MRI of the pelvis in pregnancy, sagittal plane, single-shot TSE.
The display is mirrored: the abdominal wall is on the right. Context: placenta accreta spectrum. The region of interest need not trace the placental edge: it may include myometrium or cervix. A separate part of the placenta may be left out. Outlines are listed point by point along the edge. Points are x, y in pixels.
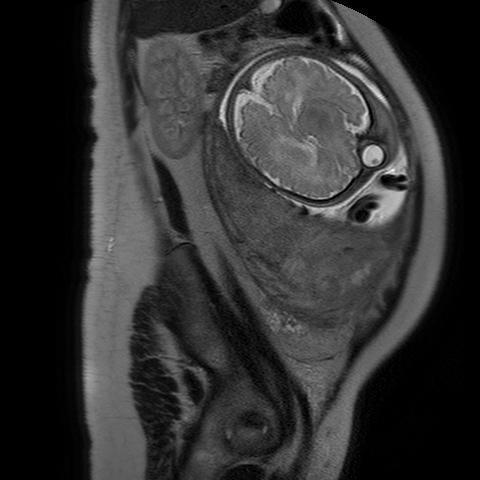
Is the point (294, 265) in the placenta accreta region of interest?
Yes, it is inside.
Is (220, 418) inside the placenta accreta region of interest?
No, it is outside.
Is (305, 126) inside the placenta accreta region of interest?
No.
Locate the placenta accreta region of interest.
Placenta accreta region of interest: outline 208,116 207,180 243,263 278,303 315,323 342,325 370,304 391,271 399,221 379,230 300,212 251,177.